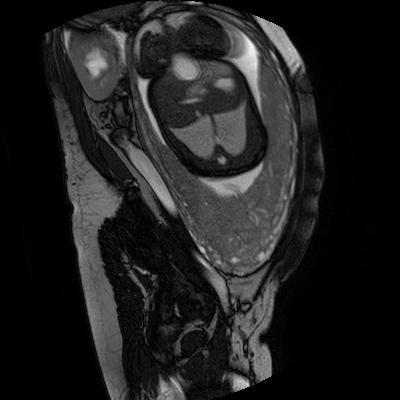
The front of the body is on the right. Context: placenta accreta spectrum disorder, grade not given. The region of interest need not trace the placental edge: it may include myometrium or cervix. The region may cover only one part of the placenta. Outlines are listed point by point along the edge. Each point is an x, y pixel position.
Placental MRI, sagittal, balanced turbo field echo.
{"placental region of interest": "outline 271,54 263,56 260,74 266,163 244,194 217,196 146,136 148,152 199,251 217,269 232,274 260,269 275,251 294,203 299,167 295,98 285,71"}
The region takes up about 8% of the picture's area. It spans about 55% of the picture's height.